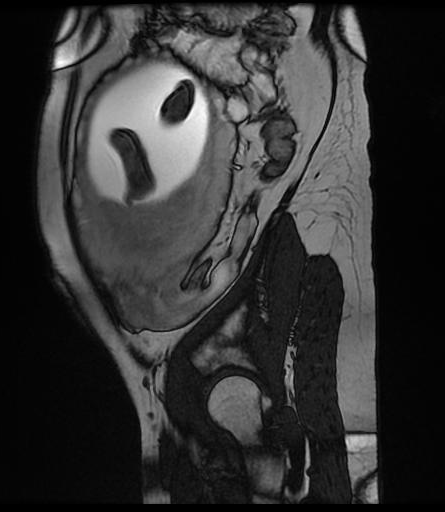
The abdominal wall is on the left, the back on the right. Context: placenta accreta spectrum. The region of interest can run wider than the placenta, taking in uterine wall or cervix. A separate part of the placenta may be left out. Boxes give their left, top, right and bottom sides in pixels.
MRI of the pelvis in pregnancy, sagittal plane, balanced SSFP.
{"placenta accreta region of interest": "box left=73, top=176, right=215, bottom=297"}
The region is at most about 60% as thick as it is long. It fills about 5% of the picture.